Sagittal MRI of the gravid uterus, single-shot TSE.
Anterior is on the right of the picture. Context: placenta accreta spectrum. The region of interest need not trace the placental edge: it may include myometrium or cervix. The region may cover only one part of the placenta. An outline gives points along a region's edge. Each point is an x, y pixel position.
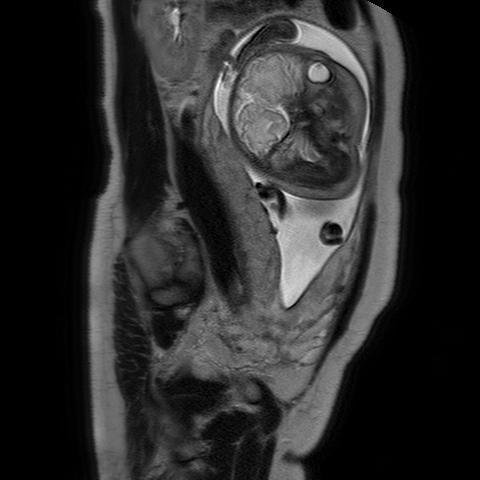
The placenta accreta region of interest takes up about 6% of the picture's area. It spans about 55% of the picture's height.
{"placenta accreta region of interest": "outline (207, 99) (199, 148) (239, 246) (246, 334) (262, 363) (305, 366) (320, 350) (337, 312) (352, 293) (361, 251) (358, 217) (349, 236) (312, 284) (286, 310) (277, 300) (278, 256) (271, 225)"}